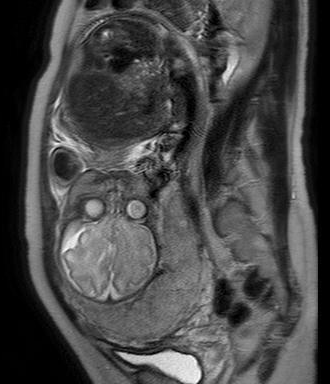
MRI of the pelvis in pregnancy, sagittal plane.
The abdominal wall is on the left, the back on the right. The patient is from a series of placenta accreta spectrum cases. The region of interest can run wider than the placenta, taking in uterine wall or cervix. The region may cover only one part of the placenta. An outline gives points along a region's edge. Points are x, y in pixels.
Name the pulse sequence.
Single-shot turbo spin echo.
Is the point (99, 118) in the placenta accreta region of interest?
No.
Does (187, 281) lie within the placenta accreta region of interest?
Yes, it lies within the region.
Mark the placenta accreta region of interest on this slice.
Placenta accreta region of interest: outline 172,182 182,188 211,265 209,308 219,325 209,339 151,350 117,347 85,333 69,317 57,278 75,296 98,306 117,307 137,299 163,265 160,195.